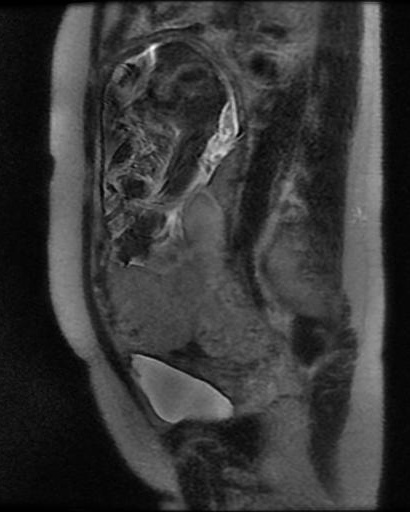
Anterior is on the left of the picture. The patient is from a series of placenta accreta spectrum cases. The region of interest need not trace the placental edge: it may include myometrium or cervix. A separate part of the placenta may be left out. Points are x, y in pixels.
Sagittal MRI of a pregnant patient, single-shot turbo spin echo (ssh-TSE).
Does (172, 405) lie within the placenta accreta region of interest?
No, it lies outside the region.
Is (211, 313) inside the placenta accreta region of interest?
Yes, it is inside.
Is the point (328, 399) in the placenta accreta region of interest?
No, it lies outside the region.